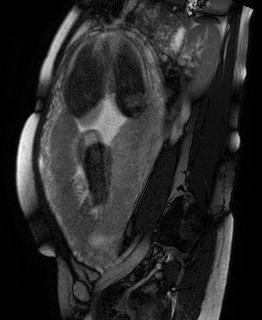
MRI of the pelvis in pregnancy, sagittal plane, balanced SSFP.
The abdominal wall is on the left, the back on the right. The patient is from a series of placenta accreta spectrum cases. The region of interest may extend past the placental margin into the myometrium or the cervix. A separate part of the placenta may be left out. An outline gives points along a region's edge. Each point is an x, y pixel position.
- From top to bottom the placenta accreta region of interest covers roughly 55% of the picture.
Placenta accreta region of interest: outline (156, 99) (162, 100) (163, 110) (160, 150) (112, 260) (97, 270) (76, 259) (45, 193) (39, 152) (46, 122) (63, 109) (77, 128) (79, 133) (72, 143) (74, 168) (67, 184) (77, 205) (85, 201) (88, 215) (97, 220) (108, 213) (113, 198) (117, 133) (127, 122) (140, 118).